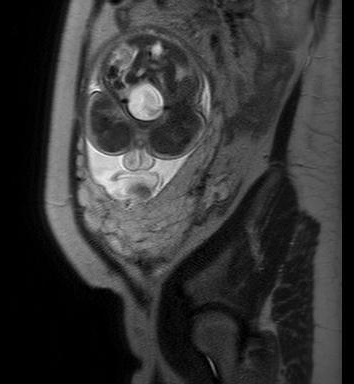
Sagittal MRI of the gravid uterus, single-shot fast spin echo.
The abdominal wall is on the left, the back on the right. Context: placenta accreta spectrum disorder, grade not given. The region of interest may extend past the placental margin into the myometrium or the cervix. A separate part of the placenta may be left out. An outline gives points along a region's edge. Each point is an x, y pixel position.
From top to bottom the placental region of interest covers roughly 40% of the picture. It takes up about 6% of the picture's area.
Position of the placental region of interest: outline (218, 112) (222, 132) (172, 253) (143, 261) (115, 251) (86, 229) (76, 189) (83, 170) (106, 197) (122, 208) (135, 207) (168, 185) (198, 148).